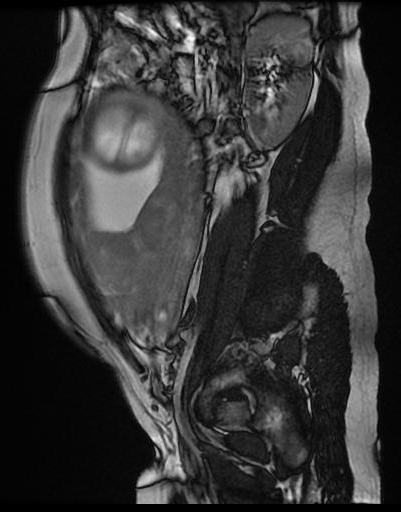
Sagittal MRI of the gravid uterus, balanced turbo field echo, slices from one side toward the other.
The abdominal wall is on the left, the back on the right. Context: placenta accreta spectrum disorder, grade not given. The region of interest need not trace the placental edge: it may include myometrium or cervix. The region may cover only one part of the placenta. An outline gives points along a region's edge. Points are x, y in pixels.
Image 1: placenta accreta region of interest, outline (160, 104) (198, 144) (207, 217) (172, 315) (134, 328) (118, 321) (79, 250) (71, 222) (70, 151) (87, 190) (85, 220) (102, 230) (132, 230) (161, 184) (167, 134).
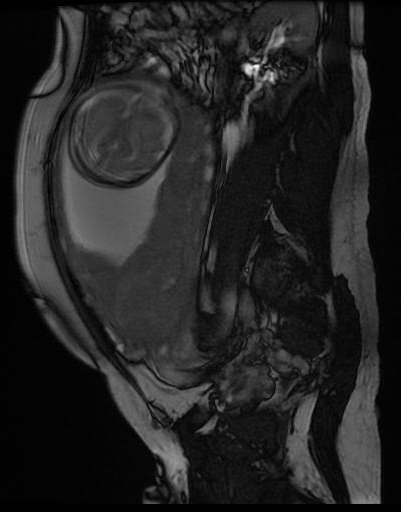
Image 2: region of interest, outline (174, 92) (200, 106) (214, 125) (213, 210) (191, 319) (163, 353) (131, 358) (84, 296) (69, 263) (69, 237) (111, 264) (122, 264) (145, 242) (183, 124).
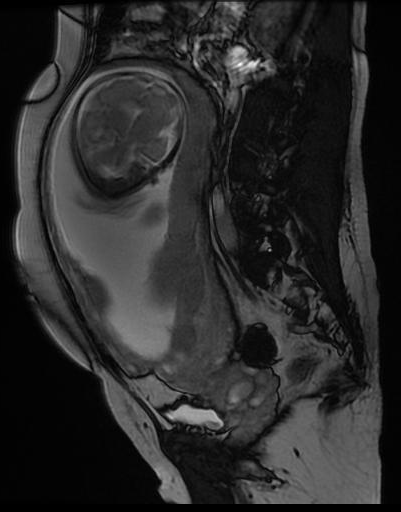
Image 3: region of interest, outline (179, 73) (185, 74) (216, 111) (206, 224) (236, 326) (228, 372) (215, 392) (205, 394) (166, 384) (154, 371) (136, 375) (125, 370) (100, 337) (70, 279) (70, 256) (76, 269) (104, 285) (102, 317) (120, 344) (144, 360) (164, 356) (177, 297) (160, 296) (154, 265) (167, 236) (169, 195) (191, 120) (191, 101).
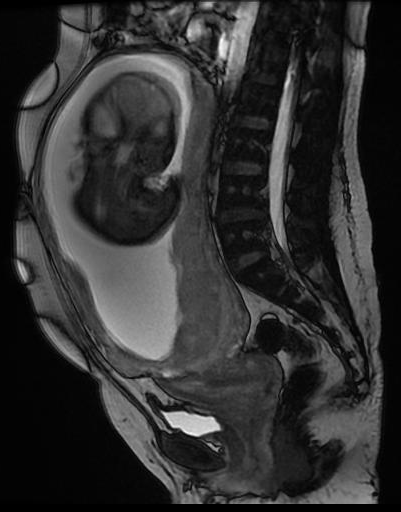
Image 4: region of interest, outline (197, 72) (214, 90) (205, 193) (216, 252) (251, 322) (239, 354) (261, 358) (269, 354) (282, 367) (282, 383) (270, 401) (251, 410) (203, 408) (167, 392) (149, 374) (129, 376) (117, 371) (90, 339) (53, 253) (53, 249) (60, 251) (84, 278) (103, 328) (120, 351) (141, 360) (168, 356) (180, 310) (173, 232) (183, 194).
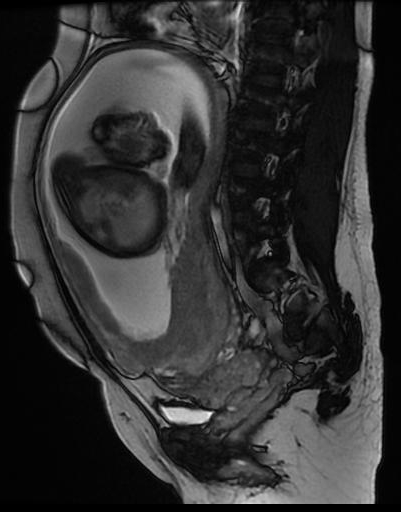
Image 5: region of interest, outline (219, 122) (213, 238) (237, 290) (239, 339) (213, 374) (199, 380) (150, 372) (126, 375) (111, 361) (88, 322) (61, 267) (57, 239) (80, 257) (108, 313) (128, 340) (158, 337) (167, 324) (169, 274) (185, 232) (203, 158).
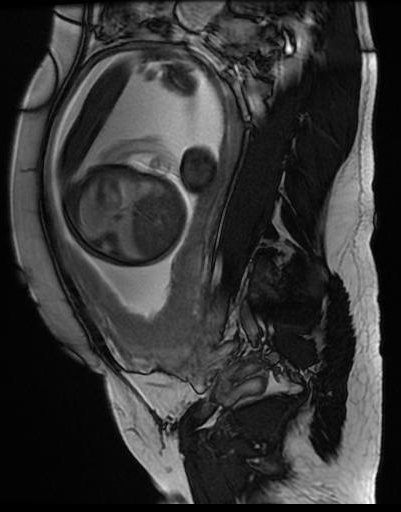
Image 6: region of interest, outline (233, 95) (241, 116) (242, 140) (210, 252) (195, 339) (179, 370) (134, 373) (121, 365) (103, 341) (56, 240) (61, 234) (77, 247) (124, 310) (154, 317) (168, 291) (169, 268) (180, 253) (195, 207) (215, 177).
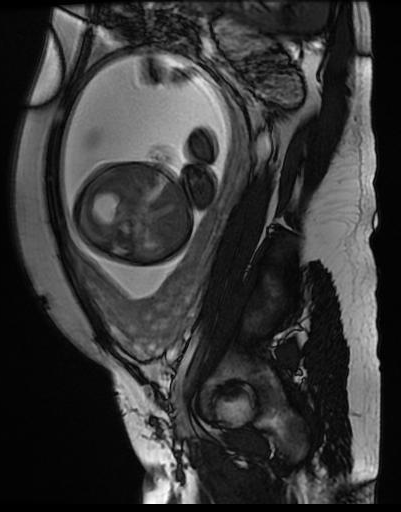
Image 7: region of interest, outline (235, 99) (249, 147) (246, 181) (210, 259) (192, 326) (166, 355) (147, 363) (136, 361) (119, 347) (98, 314) (91, 288) (73, 260) (70, 241) (96, 262) (107, 285) (133, 298) (147, 296) (180, 260) (217, 195) (235, 141).